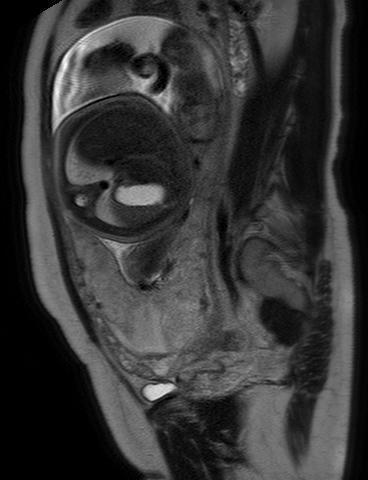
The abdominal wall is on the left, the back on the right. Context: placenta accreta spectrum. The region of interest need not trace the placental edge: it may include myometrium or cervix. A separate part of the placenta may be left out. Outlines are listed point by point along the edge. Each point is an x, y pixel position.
Sagittal MRI of the gravid uterus, single-shot TSE.
Region of interest for placenta accreta: outline (224, 107) (209, 245) (219, 328) (199, 354) (166, 377) (150, 379) (124, 370) (102, 343) (66, 254) (59, 213) (104, 245) (128, 285) (154, 286) (167, 270) (170, 246) (195, 199) (201, 161) (222, 124).
- The region takes up about 10% of the picture's area.